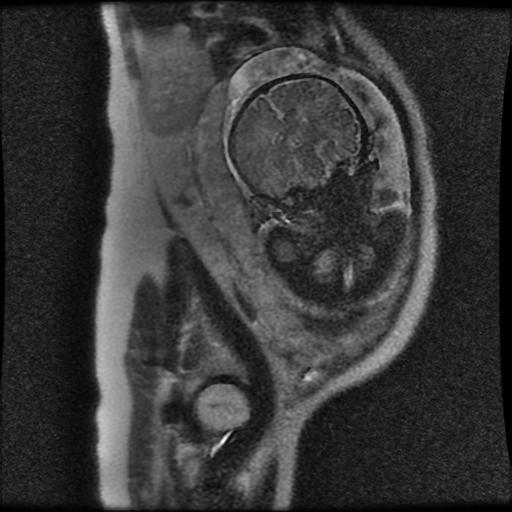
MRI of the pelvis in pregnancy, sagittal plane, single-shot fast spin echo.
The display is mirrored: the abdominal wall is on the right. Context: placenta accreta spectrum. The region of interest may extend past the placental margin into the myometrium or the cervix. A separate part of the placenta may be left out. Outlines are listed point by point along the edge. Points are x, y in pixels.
Position of the region of interest for placenta accreta: outline 226,79 211,91 196,130 194,162 210,217 240,273 260,327 299,365 346,357 385,331 391,317 388,305 378,305 357,328 332,338 305,332 265,268 222,156.
- At its thickest the region measures about 10% of its long extent.